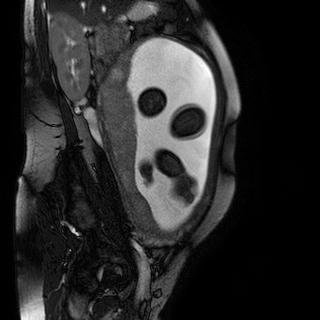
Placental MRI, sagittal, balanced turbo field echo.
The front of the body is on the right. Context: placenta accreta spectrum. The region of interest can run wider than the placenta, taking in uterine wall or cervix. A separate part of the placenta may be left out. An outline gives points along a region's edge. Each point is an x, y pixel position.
{"placental region of interest": "outline 136,41 125,47 109,69 96,111 120,202 131,222 134,239 153,245 165,243 173,237 161,233 149,213 147,202 135,190 131,175 136,131 131,99 124,88 124,80"}
The region takes up about 5% of the picture's area.